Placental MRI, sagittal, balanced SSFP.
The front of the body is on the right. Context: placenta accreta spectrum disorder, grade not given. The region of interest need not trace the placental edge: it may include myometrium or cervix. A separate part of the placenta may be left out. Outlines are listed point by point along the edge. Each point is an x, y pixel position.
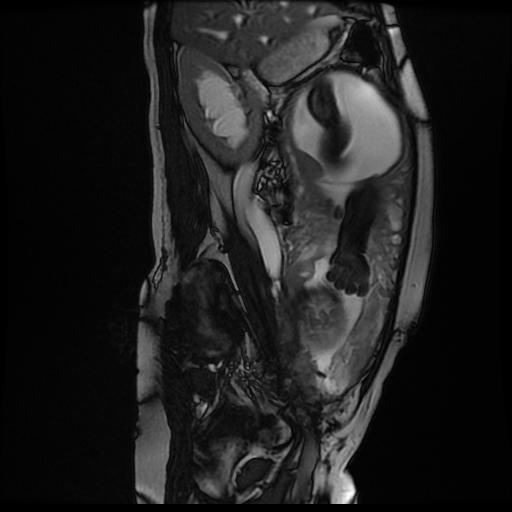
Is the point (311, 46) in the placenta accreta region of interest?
No, it is outside.
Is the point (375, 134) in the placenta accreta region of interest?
No.
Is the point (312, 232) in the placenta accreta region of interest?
Yes, it lies within the region.
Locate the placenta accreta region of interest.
Placenta accreta region of interest: outline 296,175 293,228 283,239 283,263 273,307 281,359 303,394 323,405 347,394 375,359 394,272 396,237 386,215 373,228 367,300 331,370 319,383 316,362 294,339 294,288 315,267 317,254 331,241 335,227.